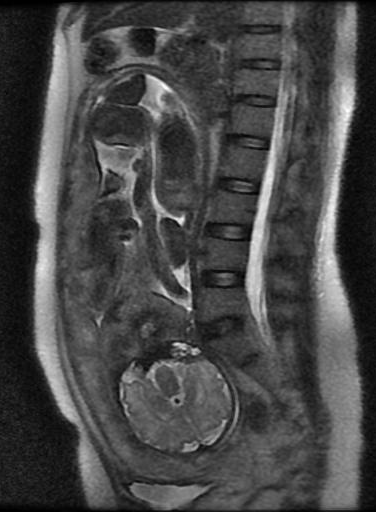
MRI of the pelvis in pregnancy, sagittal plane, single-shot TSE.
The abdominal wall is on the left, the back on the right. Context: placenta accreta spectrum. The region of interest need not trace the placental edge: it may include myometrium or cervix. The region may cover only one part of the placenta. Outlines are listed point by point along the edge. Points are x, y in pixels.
Placenta accreta region of interest: outline 79,120 85,138 94,150 95,165 89,180 88,209 83,223 79,289 89,313 94,351 112,415 134,445 156,457 202,464 232,450 220,466 194,472 182,479 148,477 135,470 113,446 81,386 61,300 61,206 68,146.
From top to bottom the region covers roughly 70% of the picture. It takes up about 5% of the picture's area.